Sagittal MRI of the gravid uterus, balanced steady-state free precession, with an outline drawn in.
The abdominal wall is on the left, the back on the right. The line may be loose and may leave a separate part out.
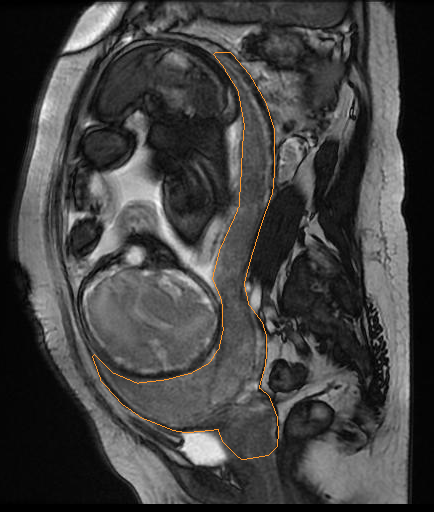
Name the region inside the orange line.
The placental region of interest. It is at most about 15% as thick as it is long.